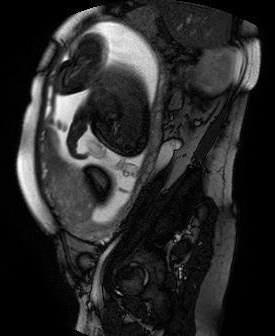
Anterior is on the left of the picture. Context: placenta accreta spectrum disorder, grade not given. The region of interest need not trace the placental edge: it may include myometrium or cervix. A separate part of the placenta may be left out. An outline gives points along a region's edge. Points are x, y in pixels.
Sagittal MRI of the gravid uterus, balanced SSFP.
The placenta accreta region of interest is at most about 45% as thick as it is long. From top to bottom the region covers roughly 25% of the picture.
Placenta accreta region of interest: outline 68,166 73,166 81,173 86,195 93,206 89,213 92,220 103,222 115,218 114,229 103,242 95,242 70,232 53,210 46,195 53,177.